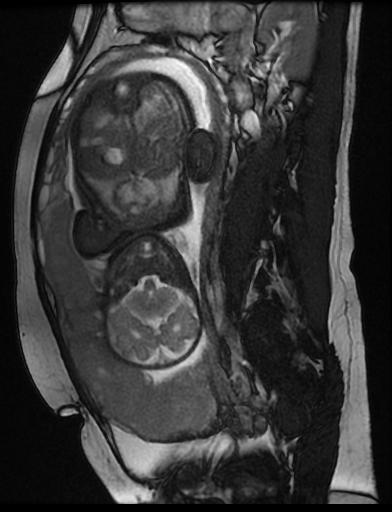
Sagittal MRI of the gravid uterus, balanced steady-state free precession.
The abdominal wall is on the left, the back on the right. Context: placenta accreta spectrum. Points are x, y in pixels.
Position of the fetal trunk: (117, 132).
Position of the fetal limb: (204, 151) and (96, 235).
Position of the paraspinal muscle: (305, 223).
Position of the fetal brain: (121, 322).
Position of the placenta: (87, 356) and (131, 404).
Position of the gluteal muscle: (310, 402).